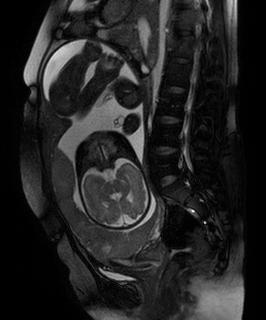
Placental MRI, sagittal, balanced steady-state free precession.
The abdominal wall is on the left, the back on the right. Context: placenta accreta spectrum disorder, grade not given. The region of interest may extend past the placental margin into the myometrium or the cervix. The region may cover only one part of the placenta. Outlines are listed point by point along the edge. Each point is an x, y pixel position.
From top to bottom the region of interest for placenta accreta covers roughly 40% of the picture.
Region of interest for placenta accreta: outline (55, 149) (71, 163) (75, 208) (105, 231) (136, 230) (154, 214) (157, 198) (163, 201) (163, 221) (156, 240) (163, 244) (163, 255) (153, 274) (120, 272) (99, 261) (74, 236) (56, 202) (51, 182).